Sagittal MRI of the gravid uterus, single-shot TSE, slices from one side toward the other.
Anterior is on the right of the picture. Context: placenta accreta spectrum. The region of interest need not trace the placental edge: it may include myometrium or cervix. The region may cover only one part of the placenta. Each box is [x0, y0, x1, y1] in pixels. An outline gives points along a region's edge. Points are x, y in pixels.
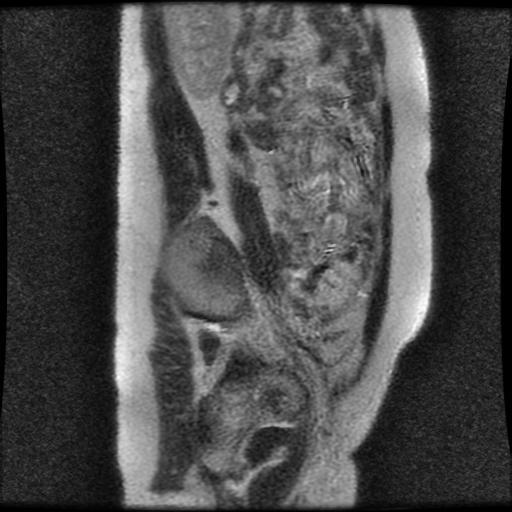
Image 1: placenta accreta region of interest, box [283, 254, 364, 319].
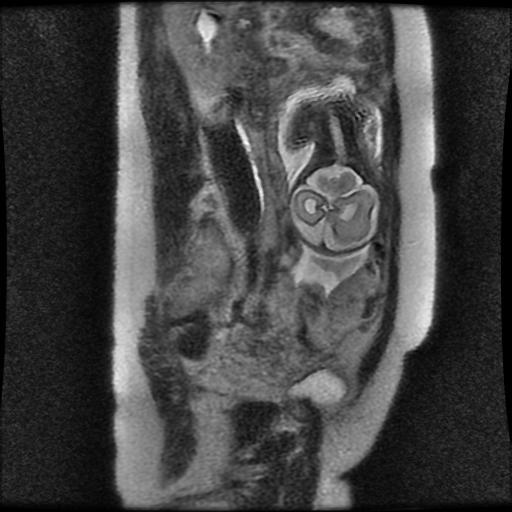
Image 2: region of interest, box [254, 264, 382, 374].
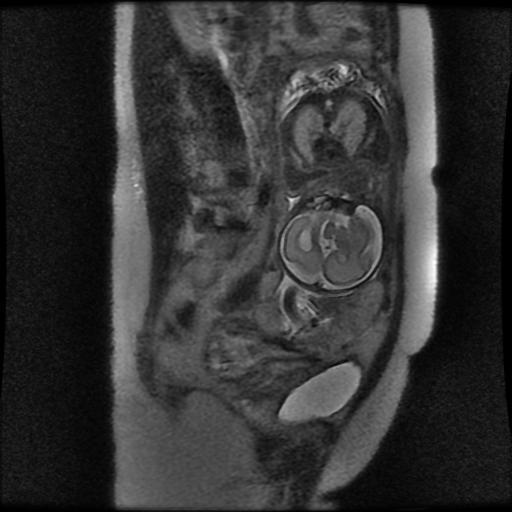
Image 3: region of interest, outline 282,192 261,268 214,322 205,344 210,373 244,398 274,393 348,349 368,333 385,293 371,283 334,299 313,298 316,319 285,337 285,315 275,299.
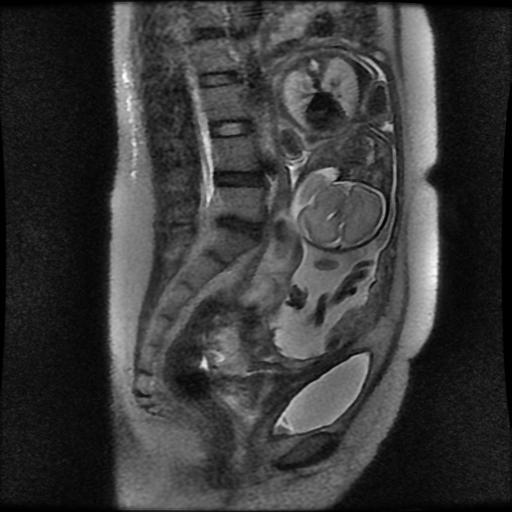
Image 4: region of interest, outline 282,184 269,240 228,302 203,350 205,377 220,392 223,405 238,420 264,414 282,404 298,387 350,347 369,328 383,307 391,277 394,249 389,246 364,308 344,317 328,347 315,358 289,359 267,332 264,317 281,298 301,248 292,228.
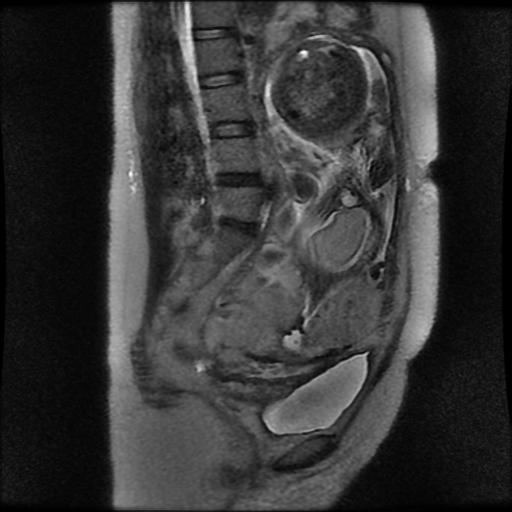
Image 5: region of interest, outline 281,190 259,244 204,326 204,363 223,391 246,405 266,406 307,380 376,327 385,307 381,281 357,273 295,351 278,342 298,322 301,305 293,212.
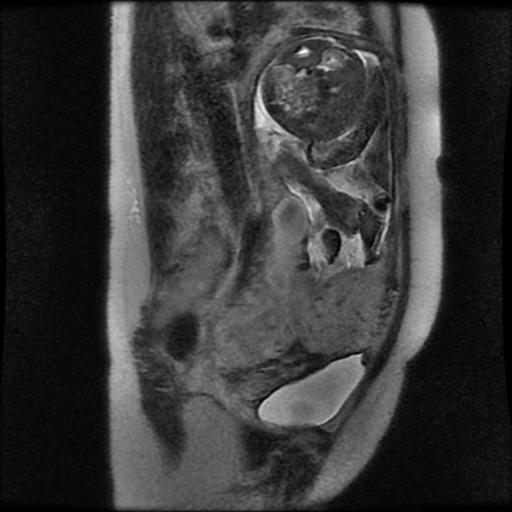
Image 6: region of interest, outline 259,167 258,235 214,333 225,385 247,400 331,360 360,354 387,314 395,281 395,265 385,263 322,282 308,266 306,206 275,173.
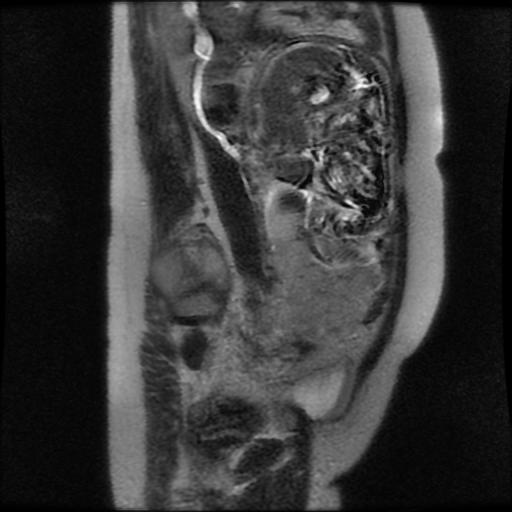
Image 7: region of interest, outline 255,176 251,194 268,279 264,303 247,323 243,356 262,386 284,385 358,350 379,327 391,251 368,265 317,263 306,255 300,215 276,207 272,191.
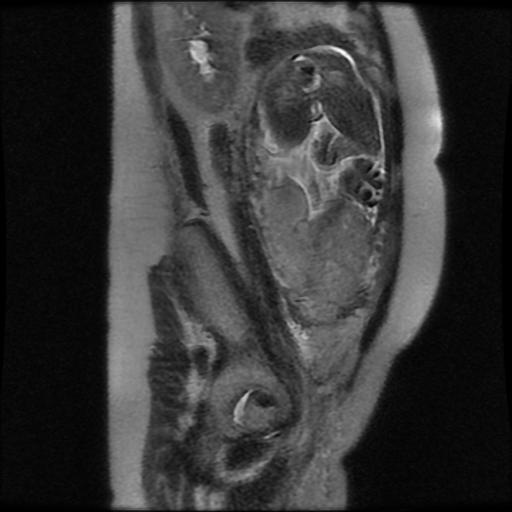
Image 8: region of interest, outline 252,119 243,146 252,211 300,325 316,328 345,316 382,278 386,224 378,220 374,226 343,201 308,220 301,188 272,164.
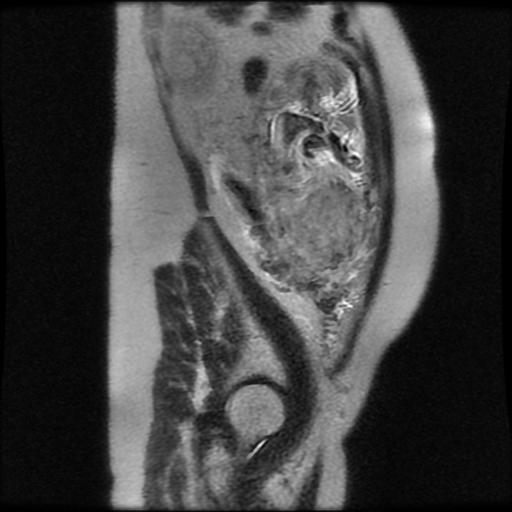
Image 9: region of interest, outline 262,137 256,148 269,260 328,308 357,279 376,209 349,183 300,181 293,165.
The region is largest on image 6.